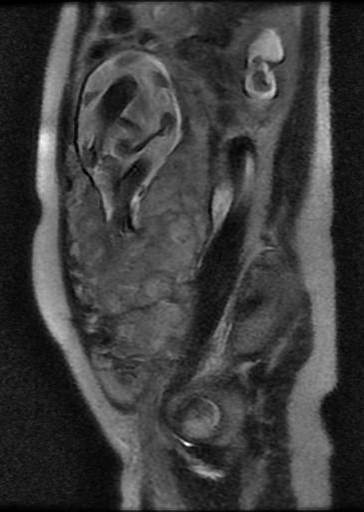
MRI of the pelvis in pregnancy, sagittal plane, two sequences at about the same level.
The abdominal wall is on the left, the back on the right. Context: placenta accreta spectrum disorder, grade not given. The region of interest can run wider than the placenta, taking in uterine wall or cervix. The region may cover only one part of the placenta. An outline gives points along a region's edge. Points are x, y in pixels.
Image 1, single-shot turbo spin echo: placental region of interest, outline 182,82 198,97 209,132 207,219 178,348 151,370 129,375 85,332 70,237 70,148 91,180 110,232 131,237 143,185 185,140 190,120.
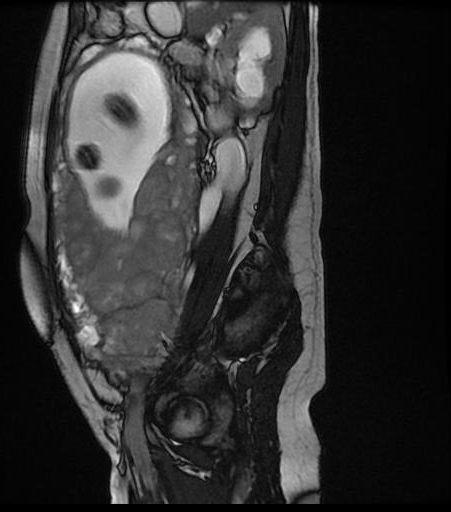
Image 2, balanced SSFP: region of interest, outline 191,96 201,196 183,234 172,331 157,361 137,374 106,369 86,355 65,299 54,180 59,150 100,225 127,235 135,188 166,154.